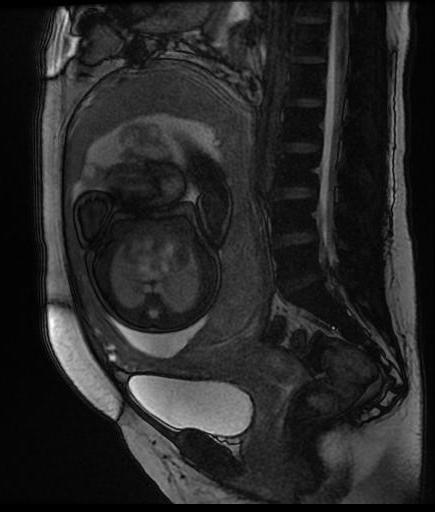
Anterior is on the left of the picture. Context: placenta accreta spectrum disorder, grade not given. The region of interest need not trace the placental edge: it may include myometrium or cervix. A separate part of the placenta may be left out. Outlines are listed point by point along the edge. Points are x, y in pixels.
Sagittal MRI of a pregnant patient, balanced turbo field echo.
- At its thickest the placenta accreta region of interest measures about 15% of its long extent.
Position of the placenta accreta region of interest: outline 160,59 204,69 244,97 254,111 257,198 273,281 260,335 267,348 289,354 303,369 295,390 271,414 238,383 187,370 177,361 217,303 224,245 234,211 233,180 209,126 195,119 164,115 125,121 92,143 68,189 67,134 82,101 104,77 138,62.